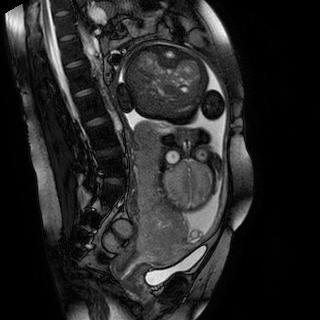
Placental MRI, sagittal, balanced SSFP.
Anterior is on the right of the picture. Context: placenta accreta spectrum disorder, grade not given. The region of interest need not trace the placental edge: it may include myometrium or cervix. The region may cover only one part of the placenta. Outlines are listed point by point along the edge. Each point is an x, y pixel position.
- The region of interest for placenta accreta takes up about 6% of the picture's area.
- It is at most about 30% as thick as it is long.
Region of interest for placenta accreta: outline 148,124 138,124 133,130 125,128 130,159 127,213 134,232 111,264 124,290 139,281 148,264 153,267 172,263 194,244 185,241 184,220 165,206 159,192 156,158 160,147 157,133.